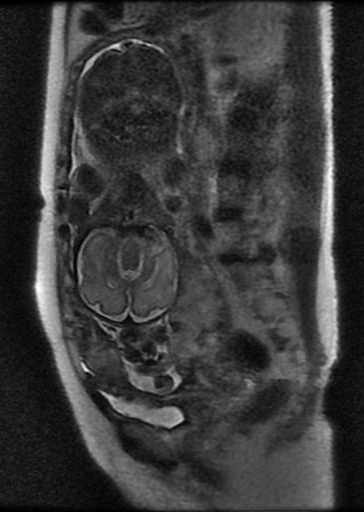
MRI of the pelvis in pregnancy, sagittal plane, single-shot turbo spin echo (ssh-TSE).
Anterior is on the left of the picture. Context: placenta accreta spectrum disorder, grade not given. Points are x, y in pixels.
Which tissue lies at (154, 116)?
Fetal trunk.
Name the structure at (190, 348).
Myometrium.
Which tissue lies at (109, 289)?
Fetal brain.
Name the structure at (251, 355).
Rectum or sigmoid colon.